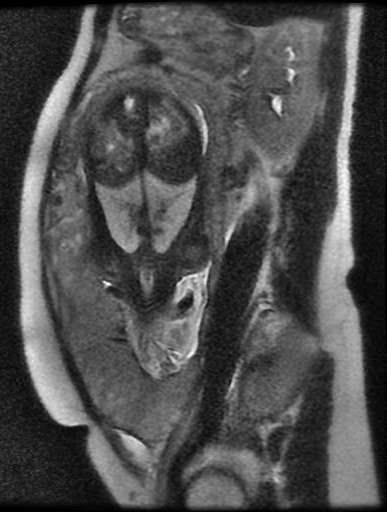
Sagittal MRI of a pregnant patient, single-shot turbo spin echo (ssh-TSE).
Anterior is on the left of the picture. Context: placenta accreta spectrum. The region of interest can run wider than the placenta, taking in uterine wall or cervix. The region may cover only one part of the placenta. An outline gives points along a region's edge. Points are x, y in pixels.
Region of interest for placenta accreta: outline 77,180 87,261 117,310 129,353 152,373 169,376 189,359 201,373 174,434 160,444 106,416 81,378 47,290 47,234.
The region fills about 7% of the picture. From top to bottom the region covers roughly 50% of the picture.